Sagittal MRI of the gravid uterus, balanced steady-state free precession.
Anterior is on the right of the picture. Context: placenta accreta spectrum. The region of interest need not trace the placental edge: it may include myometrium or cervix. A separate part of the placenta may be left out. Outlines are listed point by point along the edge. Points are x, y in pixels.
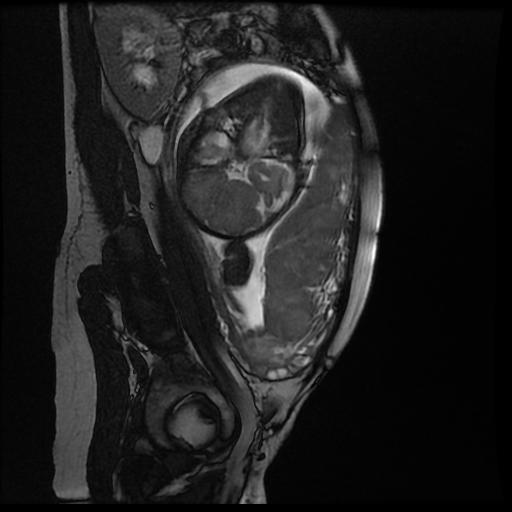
The placental region of interest spans about 55% of the picture's height. At its thickest the region measures about 30% of its long extent.
Placental region of interest: outline 333,106 304,191 266,252 267,330 237,335 224,325 230,349 257,378 299,374 334,317 354,226 356,176 348,124.